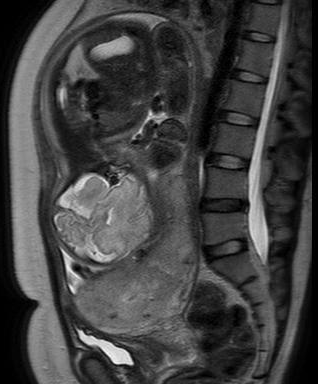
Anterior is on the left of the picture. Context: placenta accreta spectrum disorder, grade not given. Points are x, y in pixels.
Sagittal MRI of the gravid uterus, single-shot TSE.
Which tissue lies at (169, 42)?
Fetal limb.
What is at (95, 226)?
Fetal brain.
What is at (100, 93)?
Fetal trunk.
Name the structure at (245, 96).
Maternal vertebral body.
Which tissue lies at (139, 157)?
Fetal face or neck.